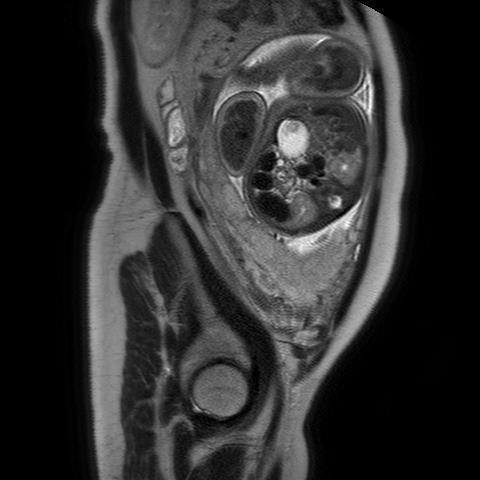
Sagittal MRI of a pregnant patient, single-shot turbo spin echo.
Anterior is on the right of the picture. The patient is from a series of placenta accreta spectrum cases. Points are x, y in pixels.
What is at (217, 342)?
Hip bone.
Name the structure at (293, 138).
Fetal trunk.
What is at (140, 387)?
Gluteal muscle.
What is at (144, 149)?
Paraspinal muscle.
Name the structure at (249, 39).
Maternal bowel.